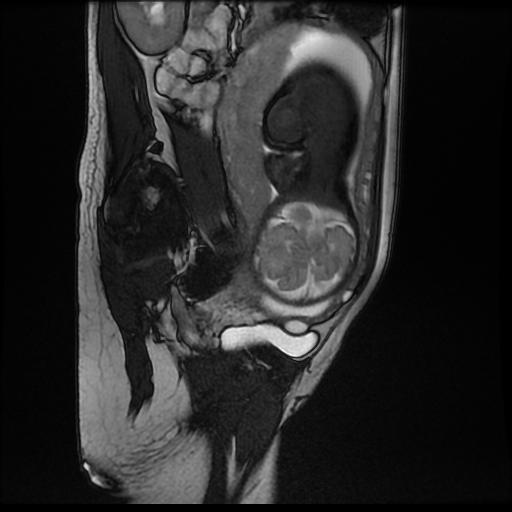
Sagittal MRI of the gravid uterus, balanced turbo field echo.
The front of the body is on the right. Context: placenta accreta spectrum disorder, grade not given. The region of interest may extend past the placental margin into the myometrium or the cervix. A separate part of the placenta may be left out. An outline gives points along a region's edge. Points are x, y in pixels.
From top to bottom the placental region of interest covers roughly 55% of the picture.
Placental region of interest: outline (290, 21) (268, 29) (245, 47) (223, 82) (215, 112) (222, 168) (238, 231) (233, 286) (251, 297) (260, 290) (247, 267) (253, 232) (271, 194) (259, 140) (260, 119) (300, 30).